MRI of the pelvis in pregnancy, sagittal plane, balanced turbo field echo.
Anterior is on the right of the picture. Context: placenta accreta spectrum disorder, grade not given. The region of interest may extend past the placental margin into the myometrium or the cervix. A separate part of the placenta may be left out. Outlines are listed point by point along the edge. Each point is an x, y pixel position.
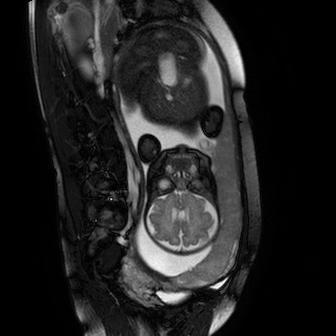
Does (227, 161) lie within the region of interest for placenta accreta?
Yes, it lies within the region.
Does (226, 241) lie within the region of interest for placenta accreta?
Yes, it lies within the region.
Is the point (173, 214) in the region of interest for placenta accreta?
No, it lies outside the region.
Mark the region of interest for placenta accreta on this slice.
Region of interest for placenta accreta: outline 229,105 215,150 220,223 214,245 198,262 177,276 147,275 153,289 158,292 179,292 203,285 217,280 229,270 241,218 236,125.